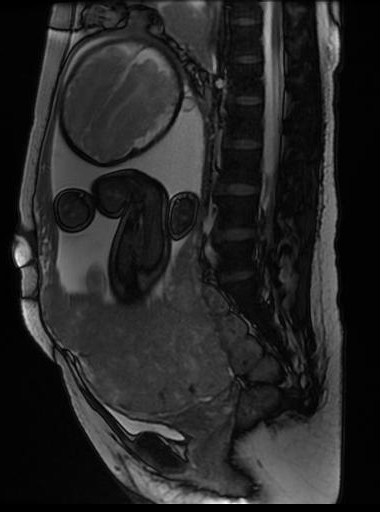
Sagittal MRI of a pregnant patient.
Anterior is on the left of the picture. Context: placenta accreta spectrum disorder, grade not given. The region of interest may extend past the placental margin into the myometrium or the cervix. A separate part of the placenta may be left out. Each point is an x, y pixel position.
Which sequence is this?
Balanced SSFP.
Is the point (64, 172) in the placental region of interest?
No.
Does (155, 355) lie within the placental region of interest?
Yes, it lies within the region.
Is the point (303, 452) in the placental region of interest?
No, it lies outside the region.